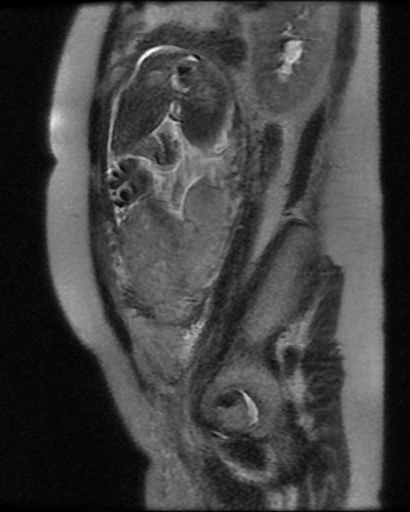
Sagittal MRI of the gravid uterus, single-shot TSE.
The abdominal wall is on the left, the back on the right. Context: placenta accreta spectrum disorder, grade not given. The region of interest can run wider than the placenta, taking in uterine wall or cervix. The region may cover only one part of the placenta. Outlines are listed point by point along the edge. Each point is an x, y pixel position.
Placental region of interest: outline 239,119 248,146 239,211 191,325 175,328 146,316 109,278 105,224 113,220 117,226 148,201 183,220 190,188 219,164.
- The region fills about 7% of the picture.